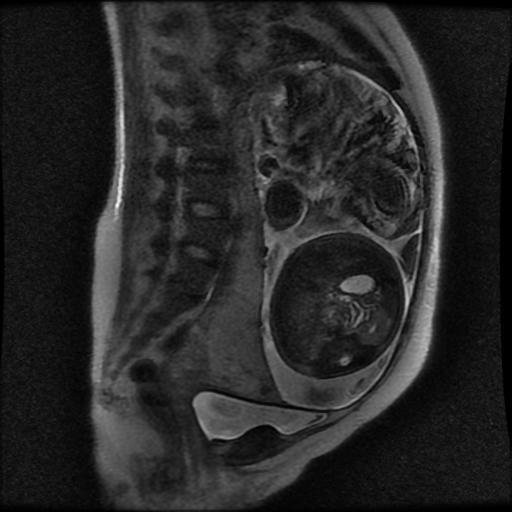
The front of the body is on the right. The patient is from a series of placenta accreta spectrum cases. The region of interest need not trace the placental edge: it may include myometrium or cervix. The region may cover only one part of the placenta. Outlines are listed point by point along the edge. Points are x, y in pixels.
Sagittal MRI of a pregnant patient, single-shot turbo spin echo (ssh-TSE).
{"placental region of interest": "outline 230,117 230,155 238,199 233,243 204,312 183,338 161,379 171,395 215,389 279,403 259,339 260,214 250,133 241,119"}
From top to bottom the region covers roughly 55% of the picture. It is at most about 25% as thick as it is long.